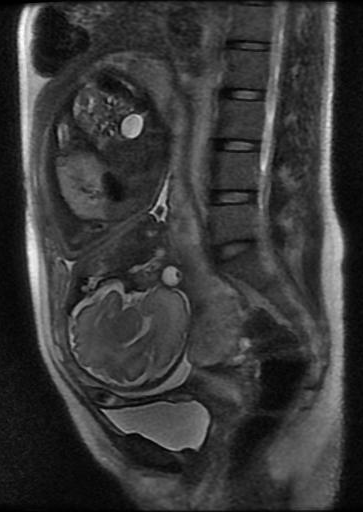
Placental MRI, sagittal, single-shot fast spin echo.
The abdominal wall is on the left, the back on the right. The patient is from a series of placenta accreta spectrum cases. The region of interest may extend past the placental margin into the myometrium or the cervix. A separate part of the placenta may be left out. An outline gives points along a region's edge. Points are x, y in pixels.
Placental region of interest: outline (122, 50) (155, 53) (169, 63) (171, 81) (186, 102) (190, 137) (184, 179) (197, 210) (201, 244) (242, 303) (243, 320) (234, 356) (219, 368) (251, 386) (250, 405) (244, 417) (235, 421) (228, 422) (199, 396) (184, 391) (192, 365) (188, 353) (196, 308) (186, 271) (172, 255) (168, 236) (173, 174) (170, 123) (151, 91) (135, 77) (108, 69) (88, 76) (106, 53).
- The region takes up about 7% of the picture's area.